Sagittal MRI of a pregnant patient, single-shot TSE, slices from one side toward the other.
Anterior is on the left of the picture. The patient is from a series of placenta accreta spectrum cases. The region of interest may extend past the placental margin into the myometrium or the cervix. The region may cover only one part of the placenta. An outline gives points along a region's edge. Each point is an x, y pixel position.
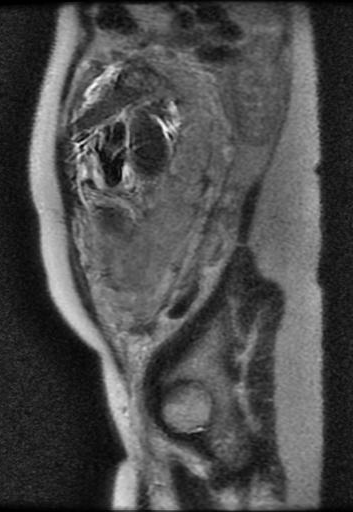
Image 1: placental region of interest, outline (168, 45) (185, 49) (222, 78) (231, 141) (214, 202) (146, 332) (120, 324) (93, 301) (72, 239) (71, 209) (119, 238) (146, 217) (183, 138) (182, 93) (143, 53).
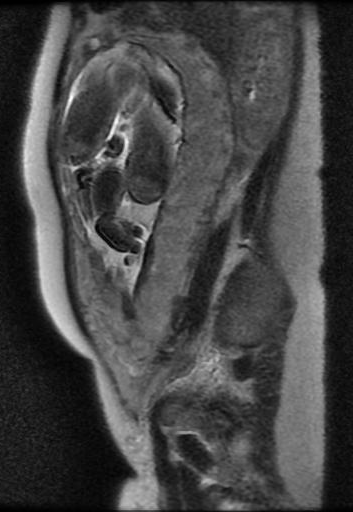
Image 2: region of interest, outline (161, 30) (190, 36) (212, 55) (229, 87) (234, 140) (212, 202) (211, 225) (185, 292) (173, 293) (172, 323) (147, 371) (125, 362) (91, 325) (74, 277) (69, 232) (94, 258) (129, 313) (136, 304) (187, 115) (182, 75) (153, 50) (125, 36).
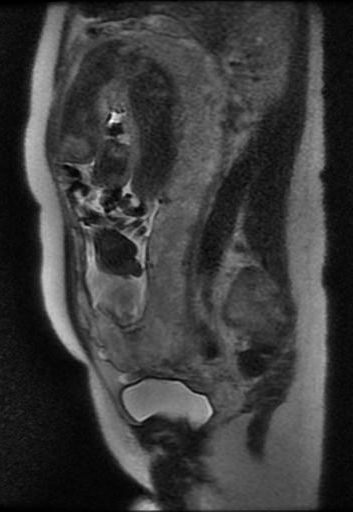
Image 3: region of interest, outline (220, 139) (217, 181) (199, 214) (190, 298) (197, 335) (191, 359) (170, 371) (124, 371) (106, 358) (97, 343) (92, 312) (102, 313) (116, 327) (138, 323) (149, 304) (151, 279) (146, 256) (160, 202).
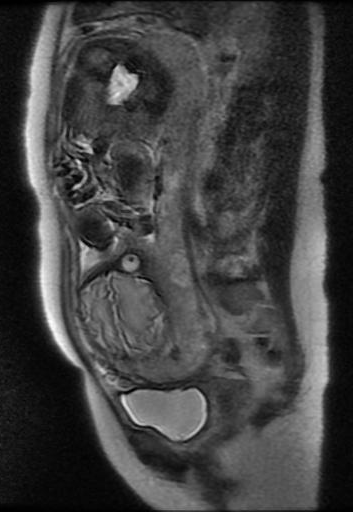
Image 4: region of interest, outline (168, 154) (179, 181) (191, 275) (207, 330) (207, 355) (196, 376) (153, 384) (134, 372) (157, 365) (176, 351) (175, 326) (151, 264) (161, 168).
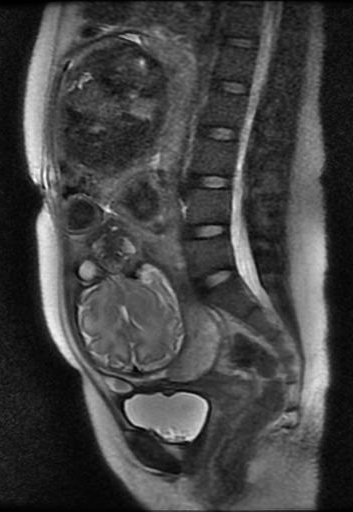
Image 5: region of interest, outline (143, 34) (187, 48) (196, 66) (198, 92) (187, 124) (180, 176) (179, 221) (182, 259) (191, 287) (208, 308) (222, 317) (230, 365) (255, 376) (258, 390) (255, 399) (251, 401) (237, 404) (217, 394) (167, 379) (168, 369) (186, 345) (188, 328) (181, 296) (163, 243) (163, 233) (171, 217) (171, 195) (163, 172) (163, 144) (176, 105) (180, 83) (178, 74) (151, 49) (143, 39).
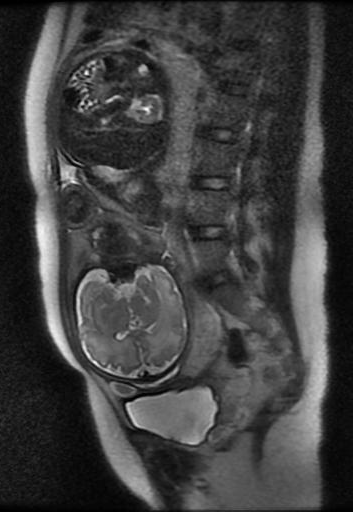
Image 6: region of interest, outline (158, 37) (189, 55) (201, 70) (183, 233) (198, 287) (220, 314) (222, 339) (210, 369) (192, 382) (174, 382) (183, 367) (190, 334) (188, 304) (180, 274) (164, 238) (172, 214) (166, 185) (173, 153) (176, 102) (172, 77) (160, 56).
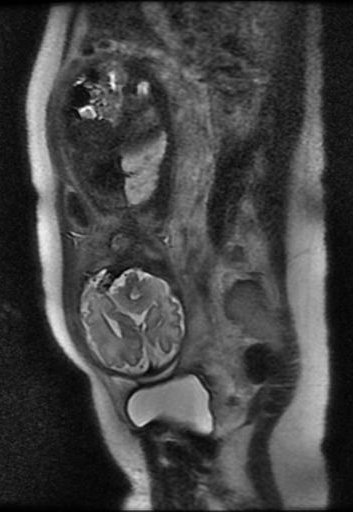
Image 7: region of interest, outline (158, 65) (176, 67) (197, 98) (203, 144) (198, 191) (188, 231) (191, 256) (209, 315) (209, 343) (195, 369) (181, 371) (178, 368) (188, 318) (167, 248) (179, 166) (177, 131).
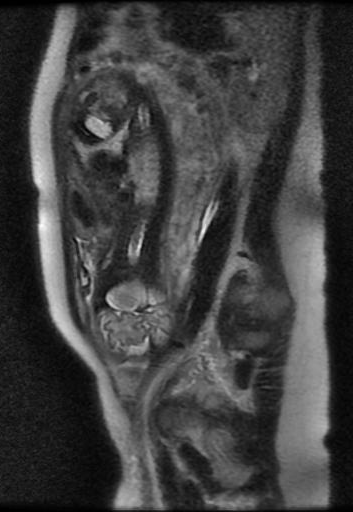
Image 8: region of interest, outline (143, 62) (178, 70) (196, 80) (213, 100) (221, 128) (217, 168) (195, 233) (193, 268) (173, 313) (166, 291) (166, 247) (178, 164) (171, 124) (158, 93) (138, 72).